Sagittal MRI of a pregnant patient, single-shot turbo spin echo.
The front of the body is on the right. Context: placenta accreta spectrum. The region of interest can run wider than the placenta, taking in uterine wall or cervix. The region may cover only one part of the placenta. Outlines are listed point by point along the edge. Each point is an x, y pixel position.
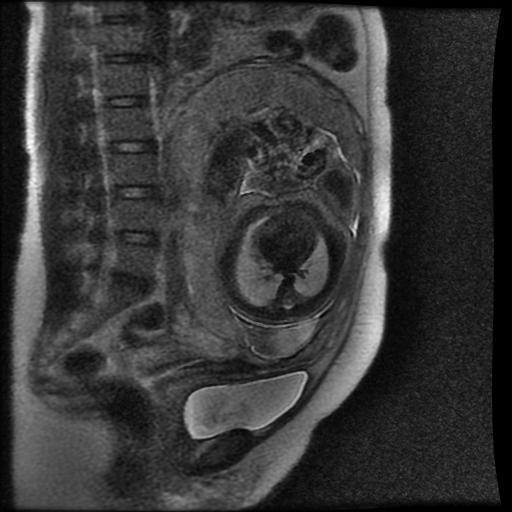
Position of the placental region of interest: outline 271,58 239,63 200,84 170,114 164,170 173,207 172,326 123,355 137,384 156,396 266,367 240,338 215,282 200,179 210,135 233,112 283,104 336,133 353,167 364,167 361,122 347,100 331,82.
- The region spans about 65% of the picture's height.
- It is at most about 20% as thick as it is long.